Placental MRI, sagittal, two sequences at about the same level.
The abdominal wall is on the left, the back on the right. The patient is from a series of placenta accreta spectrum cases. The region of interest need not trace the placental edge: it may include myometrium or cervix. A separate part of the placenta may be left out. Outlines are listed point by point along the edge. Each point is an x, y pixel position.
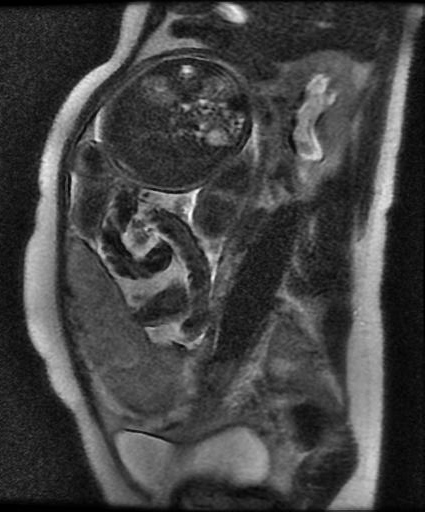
Image 1, single-shot turbo spin echo: placental region of interest, outline (71, 232) (117, 287) (149, 342) (190, 353) (197, 381) (187, 418) (140, 420) (104, 408) (90, 392) (62, 301) (62, 257).
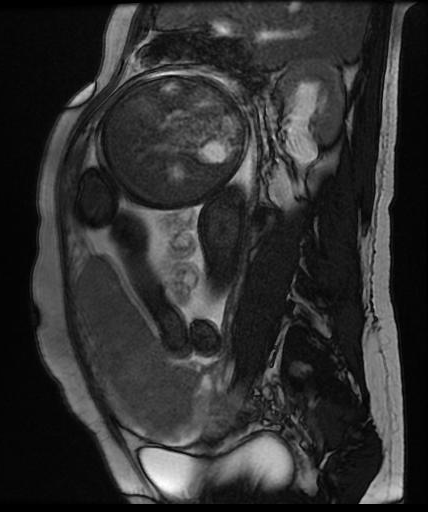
Image 2, balanced turbo field echo: region of interest, outline (92, 252) (117, 272) (168, 361) (213, 363) (211, 407) (194, 443) (154, 443) (115, 420) (92, 369) (75, 302) (77, 274).